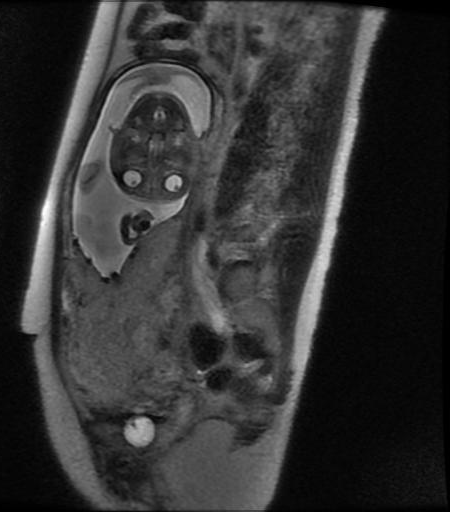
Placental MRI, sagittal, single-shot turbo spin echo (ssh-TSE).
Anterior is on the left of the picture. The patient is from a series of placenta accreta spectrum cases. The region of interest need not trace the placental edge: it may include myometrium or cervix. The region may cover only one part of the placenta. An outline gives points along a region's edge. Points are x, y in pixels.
- The placenta accreta region of interest takes up about 8% of the picture's area.
Position of the placenta accreta region of interest: outline 184,211 183,352 191,380 184,398 157,419 105,419 75,387 64,348 68,234 99,275 114,279 153,230.